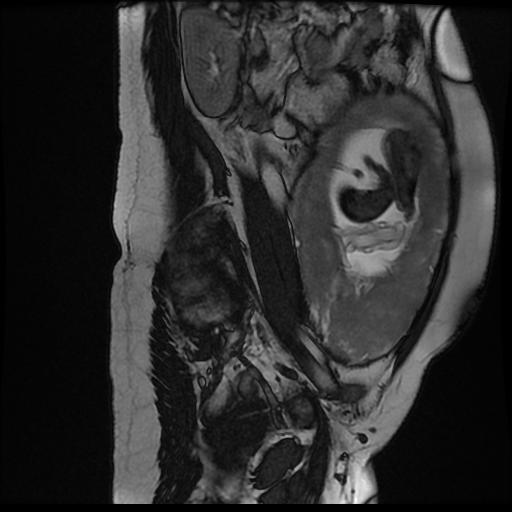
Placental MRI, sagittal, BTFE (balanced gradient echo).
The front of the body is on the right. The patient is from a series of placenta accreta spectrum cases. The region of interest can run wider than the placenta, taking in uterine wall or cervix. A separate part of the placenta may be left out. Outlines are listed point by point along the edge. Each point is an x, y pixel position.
Measurements: The placental region of interest fills about 7% of the picture. From top to bottom the region covers roughly 50% of the picture.
Position of the placental region of interest: outline 359,111 321,133 295,181 290,206 305,299 319,333 349,365 385,352 410,327 431,286 447,202 448,157 438,133 410,119 423,151 413,226 391,265 367,279 350,274 331,209 330,170 359,129.